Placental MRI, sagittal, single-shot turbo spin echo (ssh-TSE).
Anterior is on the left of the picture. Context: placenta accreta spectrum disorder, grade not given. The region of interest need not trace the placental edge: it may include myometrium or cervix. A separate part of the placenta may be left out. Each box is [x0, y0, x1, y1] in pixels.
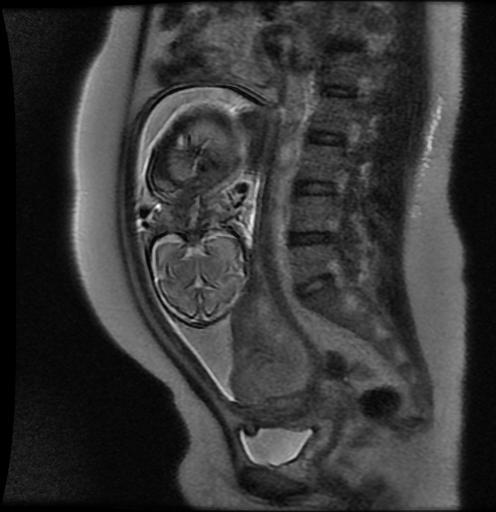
Measurements: From top to bottom the region of interest for placenta accreta covers roughly 35% of the picture. It fills about 4% of the picture.
Region of interest for placenta accreta: box [231, 239, 320, 424].